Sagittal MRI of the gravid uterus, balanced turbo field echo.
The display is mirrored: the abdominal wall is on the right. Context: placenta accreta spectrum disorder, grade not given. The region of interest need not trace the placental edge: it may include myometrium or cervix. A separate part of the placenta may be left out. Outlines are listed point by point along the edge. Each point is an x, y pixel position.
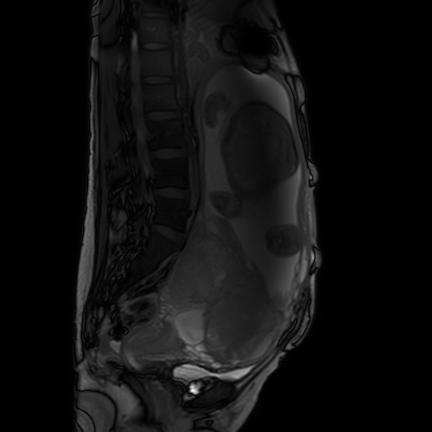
The placenta accreta region of interest fills about 9% of the picture. At its thickest the region measures about 60% of its long extent.
Placenta accreta region of interest: outline 199,207 161,289 155,318 124,339 121,353 133,370 157,360 167,365 190,362 213,371 257,363 296,318 297,295 286,293 282,299 280,292 272,292 270,297 228,222.